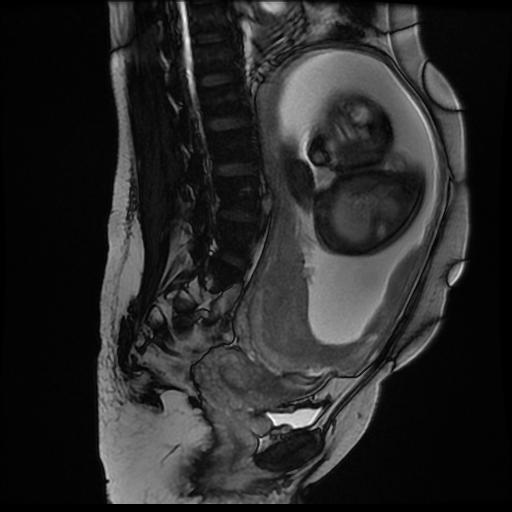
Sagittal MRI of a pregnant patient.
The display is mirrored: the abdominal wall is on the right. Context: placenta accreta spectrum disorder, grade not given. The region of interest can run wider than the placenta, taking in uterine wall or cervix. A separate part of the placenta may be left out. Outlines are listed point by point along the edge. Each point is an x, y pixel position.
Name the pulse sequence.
Balanced steady-state free precession.
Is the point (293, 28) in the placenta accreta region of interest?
No, it lies outside the region.
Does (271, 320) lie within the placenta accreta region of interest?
Yes, it lies within the region.
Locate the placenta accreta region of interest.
Placenta accreta region of interest: outline (266, 98) (262, 118) (273, 167) (273, 223) (238, 305) (236, 330) (241, 349) (226, 349) (204, 358) (196, 374) (209, 396) (239, 409) (294, 399) (317, 389) (329, 374) (354, 374) (378, 355) (403, 315) (433, 250) (449, 190) (426, 237) (393, 273) (381, 308) (360, 339) (319, 343) (311, 334) (305, 313) (305, 265) (273, 147) (276, 107).